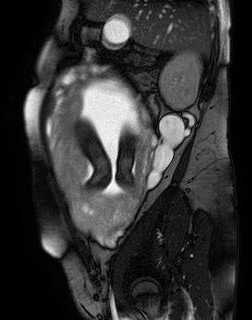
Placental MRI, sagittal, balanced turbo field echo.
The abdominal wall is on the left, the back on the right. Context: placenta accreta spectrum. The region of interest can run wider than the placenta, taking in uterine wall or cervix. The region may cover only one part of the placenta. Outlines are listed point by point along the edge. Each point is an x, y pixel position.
- The placental region of interest takes up about 8% of the picture's area.
- From top to bottom the region covers roughly 50% of the picture.
Position of the placental region of interest: outline (77, 86) (81, 102) (74, 120) (74, 142) (86, 160) (78, 184) (89, 194) (122, 198) (135, 190) (143, 106) (158, 140) (140, 206) (125, 227) (108, 240) (89, 236) (74, 226) (53, 172) (46, 138) (49, 107).